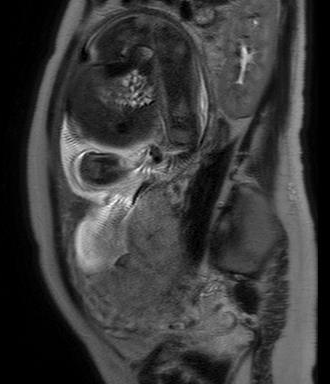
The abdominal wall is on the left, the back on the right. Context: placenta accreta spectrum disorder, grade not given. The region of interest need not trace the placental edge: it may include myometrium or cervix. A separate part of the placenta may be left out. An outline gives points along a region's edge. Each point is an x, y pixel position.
Placental MRI, sagittal, single-shot fast spin echo.
Position of the placental region of interest: outline 153,187 165,188 180,224 187,267 181,303 170,321 143,327 107,323 83,305 77,284 84,276 119,272 118,260 130,249 137,205.
- The region takes up about 7% of the picture's area.